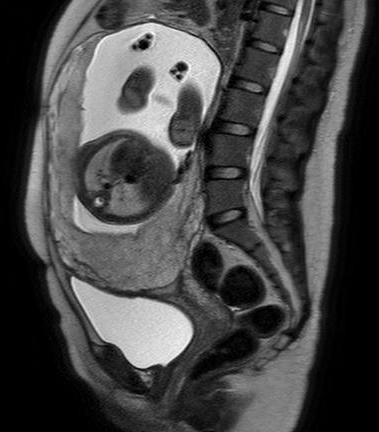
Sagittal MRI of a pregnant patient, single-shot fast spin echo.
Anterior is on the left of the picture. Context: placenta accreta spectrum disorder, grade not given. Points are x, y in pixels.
{"amniotic fluid": "(115, 60), (202, 67) and (103, 115)", "placenta": "(113, 268)", "cervix": "(212, 313)", "maternal bladder": "(111, 317) and (157, 334)", "rectum or sigmoid colon": "(234, 347)", "subcutaneous fat": "(252, 388)"}